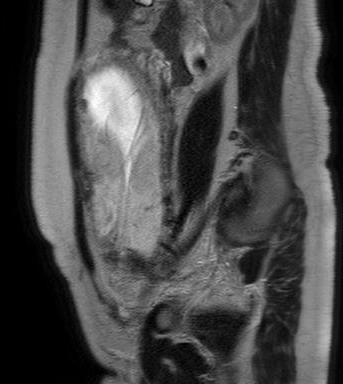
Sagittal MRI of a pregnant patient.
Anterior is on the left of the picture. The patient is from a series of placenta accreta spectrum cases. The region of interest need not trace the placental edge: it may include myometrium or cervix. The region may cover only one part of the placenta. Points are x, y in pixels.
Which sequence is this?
Single-shot fast spin echo.
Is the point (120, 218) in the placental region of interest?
Yes, it lies within the region.
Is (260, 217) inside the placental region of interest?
No.